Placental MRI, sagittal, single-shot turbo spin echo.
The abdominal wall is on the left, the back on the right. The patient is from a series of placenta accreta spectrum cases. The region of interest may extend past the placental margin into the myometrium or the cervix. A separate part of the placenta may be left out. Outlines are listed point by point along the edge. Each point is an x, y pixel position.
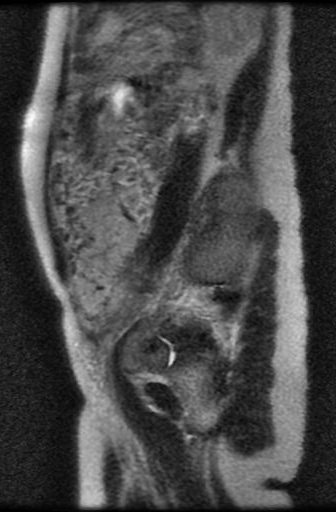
The placental region of interest fills about 5% of the picture. From top to bottom the region covers roughly 25% of the picture.
Position of the placental region of interest: outline 138,176 145,176 154,187 154,199 140,234 125,251 118,311 98,314 77,290 55,223 52,198.